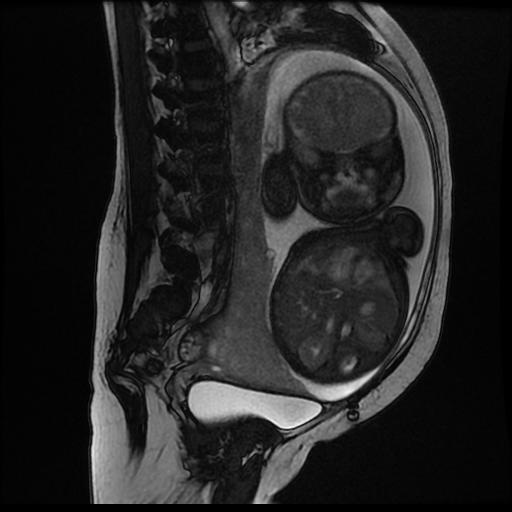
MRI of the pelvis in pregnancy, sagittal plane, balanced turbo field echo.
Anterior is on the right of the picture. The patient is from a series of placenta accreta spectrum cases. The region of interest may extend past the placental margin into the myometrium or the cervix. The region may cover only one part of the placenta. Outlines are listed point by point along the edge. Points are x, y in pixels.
Region of interest for placenta accreta: outline (282, 47) (251, 63) (238, 75) (230, 89) (228, 139) (235, 187) (234, 238) (224, 306) (208, 323) (205, 356) (210, 367) (226, 380) (272, 391) (310, 394) (286, 370) (266, 331) (264, 310) (272, 260) (261, 247) (261, 226) (254, 198) (266, 69).
The region fills about 5% of the picture.